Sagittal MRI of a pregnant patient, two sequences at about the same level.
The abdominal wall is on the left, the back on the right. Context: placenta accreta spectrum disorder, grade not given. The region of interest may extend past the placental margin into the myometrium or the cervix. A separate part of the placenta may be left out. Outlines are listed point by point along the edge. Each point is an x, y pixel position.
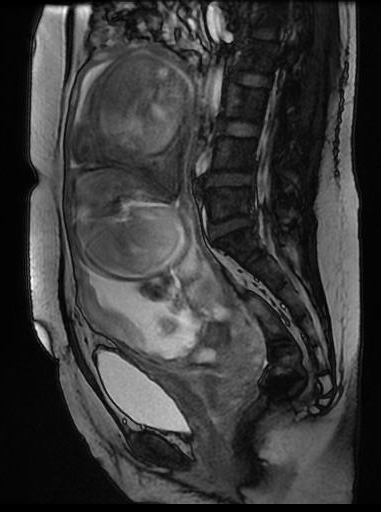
Image 1, balanced turbo field echo: region of interest for placenta accreta, outline 191,189 203,239 259,327 265,346 261,375 245,404 217,417 203,417 189,408 176,392 146,374 114,342 91,328 83,318 74,282 77,268 98,302 125,317 140,333 147,352 164,359 190,354 208,322 192,304 181,281 181,268 191,250 191,226 182,201 184,192.
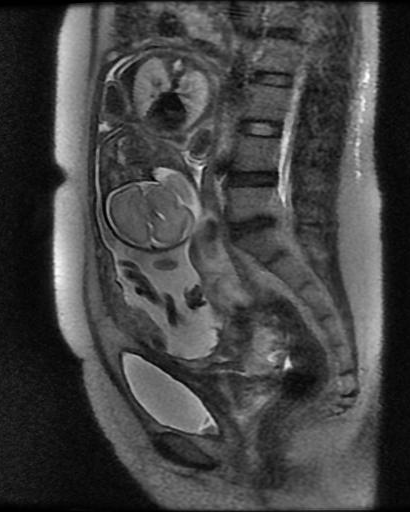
Image 2, single-shot turbo spin echo (ssh-TSE): region of interest, outline 209,184 222,240 263,302 288,350 286,377 271,392 268,405 253,420 227,414 209,404 193,387 141,347 122,328 108,307 100,277 97,249 102,246 127,308 147,317 163,347 176,358 202,359 224,332 227,317 210,298 190,248 199,228.